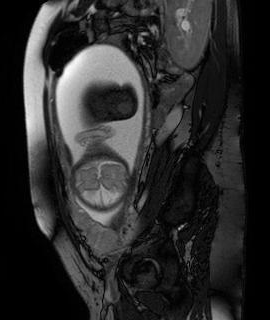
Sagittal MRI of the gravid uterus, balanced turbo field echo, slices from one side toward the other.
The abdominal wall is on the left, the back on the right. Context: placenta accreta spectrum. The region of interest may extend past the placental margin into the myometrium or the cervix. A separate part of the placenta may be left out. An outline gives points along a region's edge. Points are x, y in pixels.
Image 1: placenta accreta region of interest, outline 68,192 88,214 110,227 122,217 123,208 132,204 134,224 131,237 120,251 101,256 89,245 73,218.
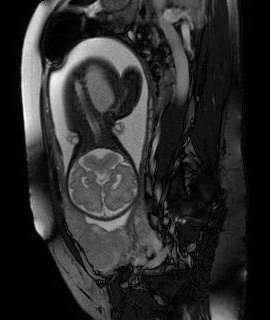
Image 2: region of interest, outline 63,177 66,199 85,217 90,226 99,226 107,231 121,229 138,200 159,241 159,252 146,263 124,261 111,268 96,269 71,233 60,195.
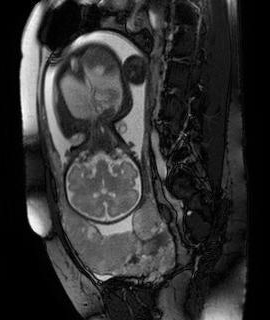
Image 3: region of interest, outline 54,157 59,161 65,197 71,209 104,237 132,231 135,214 150,187 156,209 173,246 171,259 166,267 150,275 106,274 88,268 74,251 63,227 58,205.
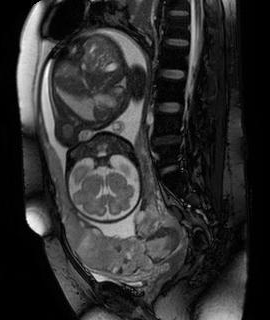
Image 4: region of interest, outline 141,127 149,167 166,207 184,229 183,243 159,271 139,279 124,281 89,270 69,248 48,165 46,141 55,152 63,176 65,194 76,213 83,221 109,238 129,239 136,234 138,214 143,201 143,181 136,141.
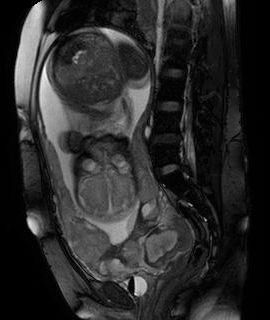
Image 5: region of interest, outline 144,112 145,153 165,195 187,220 189,246 176,275 131,274 119,282 107,282 93,277 77,260 56,223 41,125 59,158 74,215 101,230 115,245 128,238 136,223 139,200 131,140.
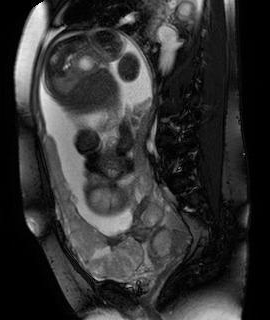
Image 6: region of interest, outline 151,108 144,147 165,198 190,238 178,257 158,274 128,280 96,277 72,254 57,217 45,136 54,142 79,213 88,225 115,239 129,229 135,214 135,147 143,118.
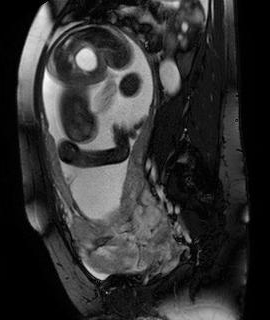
Image 7: region of interest, outline 147,124 149,126 141,155 144,178 176,242 177,256 127,272 96,270 84,259 66,221 52,175 46,141 49,135 62,175 78,206 96,222 108,219 120,207 134,144 142,127.
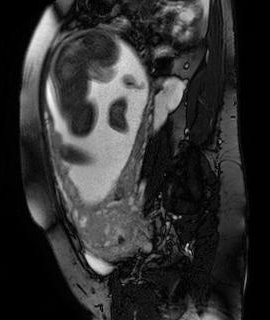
Image 8: region of interest, outline 149,104 145,139 132,180 131,195 131,201 146,220 148,248 115,262 107,261 88,250 80,241 60,203 55,187 45,111 54,131 57,152 66,176 82,201 94,204 104,199 120,177 140,133.
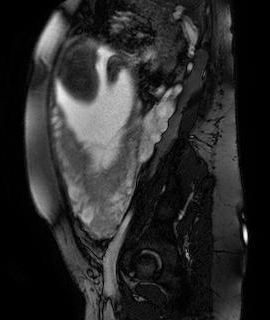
Image 9: region of interest, outline 138,99 141,122 135,147 136,170 126,207 115,229 107,237 95,239 68,192 50,123 53,106 97,174 113,165 121,153.